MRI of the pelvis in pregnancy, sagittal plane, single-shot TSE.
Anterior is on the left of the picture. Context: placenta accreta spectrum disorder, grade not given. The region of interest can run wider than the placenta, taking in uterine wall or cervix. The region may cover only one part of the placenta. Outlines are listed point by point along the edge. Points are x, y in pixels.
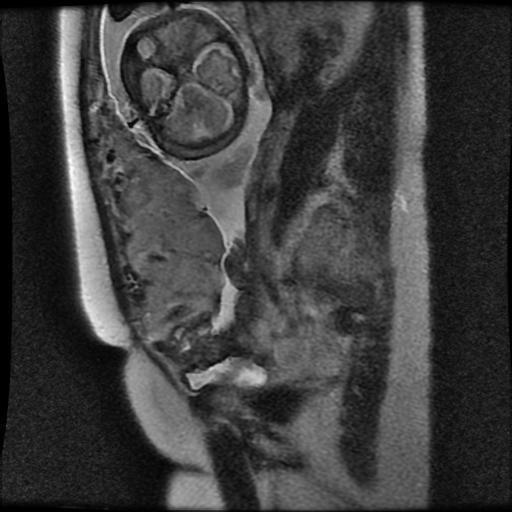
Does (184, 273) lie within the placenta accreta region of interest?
Yes, it is inside.
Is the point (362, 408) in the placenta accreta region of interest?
No, it is outside.
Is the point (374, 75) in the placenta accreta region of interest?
No, it lies outside the region.
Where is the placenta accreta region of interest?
Placenta accreta region of interest: outline (106, 93) (135, 141) (194, 188) (223, 241) (217, 305) (200, 327) (209, 331) (226, 326) (236, 313) (247, 266) (251, 166) (277, 107) (275, 144) (257, 187) (256, 222) (256, 256) (281, 322) (270, 365) (228, 358) (188, 372) (132, 319) (91, 149).